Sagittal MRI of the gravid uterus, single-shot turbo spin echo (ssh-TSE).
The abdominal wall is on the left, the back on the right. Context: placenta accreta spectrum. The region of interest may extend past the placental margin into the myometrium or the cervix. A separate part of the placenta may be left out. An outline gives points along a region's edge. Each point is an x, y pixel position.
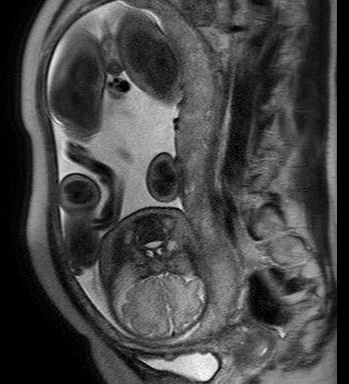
- The placenta accreta region of interest is at most about 10% as thick as it is long.
- It takes up about 9% of the picture's area.
Position of the placenta accreta region of interest: outline 164,3 173,6 211,48 220,77 212,172 217,207 241,257 232,320 244,317 271,334 274,351 263,367 245,368 231,351 216,345 187,344 212,294 204,242 187,203 185,171 177,153 186,73 163,24.